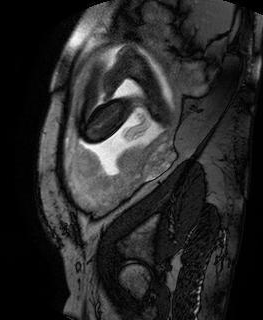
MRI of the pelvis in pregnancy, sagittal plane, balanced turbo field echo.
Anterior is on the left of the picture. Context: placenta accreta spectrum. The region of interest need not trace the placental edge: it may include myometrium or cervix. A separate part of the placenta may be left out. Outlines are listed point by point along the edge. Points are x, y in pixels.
From top to bottom the placenta accreta region of interest covers roughly 25% of the picture.
Placenta accreta region of interest: outline 168,133 165,142 146,158 145,176 134,193 100,219 77,208 63,180 68,146 82,146 113,178 120,172 116,160 122,154 134,148 147,149.